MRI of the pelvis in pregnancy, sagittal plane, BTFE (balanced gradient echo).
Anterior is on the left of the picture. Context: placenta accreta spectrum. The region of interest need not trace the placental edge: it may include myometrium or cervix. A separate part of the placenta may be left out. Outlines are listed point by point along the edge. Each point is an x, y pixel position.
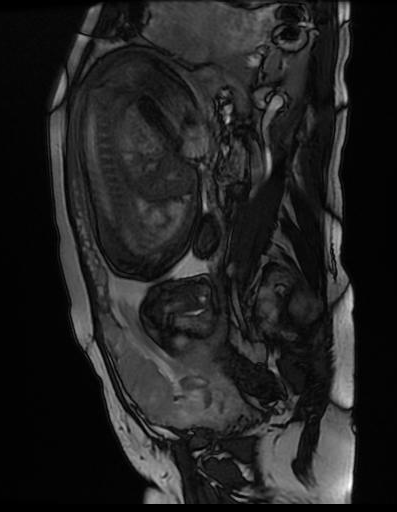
Region of interest for placenta accreta: outline 104,280 111,317 132,349 154,365 178,398 183,393 169,360 185,347 209,341 216,333 222,316 217,286 221,282 226,337 215,353 234,389 255,409 244,425 170,428 142,411 126,391 101,334 100,288.
The region spans about 30% of the picture's height.